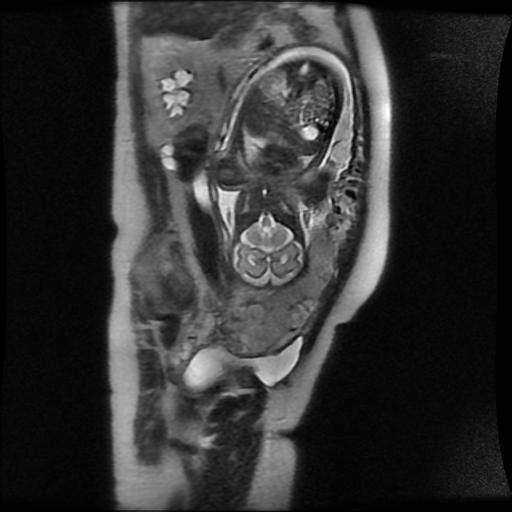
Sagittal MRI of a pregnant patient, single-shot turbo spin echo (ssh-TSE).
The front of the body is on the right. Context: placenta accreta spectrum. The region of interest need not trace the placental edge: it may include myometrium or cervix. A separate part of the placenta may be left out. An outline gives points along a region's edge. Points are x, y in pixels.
{"region of interest for placenta accreta": "outline 355,191 348,195 334,223 310,235 311,259 289,290 253,294 223,269 213,320 206,333 208,345 242,358 275,355 310,323 347,261"}
At its thickest the region measures about 30% of its long extent. It takes up about 4% of the picture's area.